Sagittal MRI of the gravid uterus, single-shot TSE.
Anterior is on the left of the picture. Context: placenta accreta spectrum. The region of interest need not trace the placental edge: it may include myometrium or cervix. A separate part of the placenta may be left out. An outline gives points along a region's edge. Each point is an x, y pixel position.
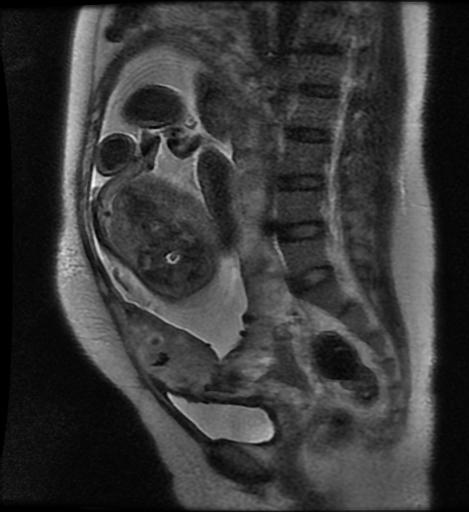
Position of the placental region of interest: outline (226, 77) (262, 114) (274, 141) (270, 239) (313, 349) (313, 393) (293, 402) (267, 395) (206, 402) (159, 384) (128, 349) (121, 303) (199, 339) (224, 364) (245, 342) (250, 296).
From top to bottom the region covers roughly 65% of the picture.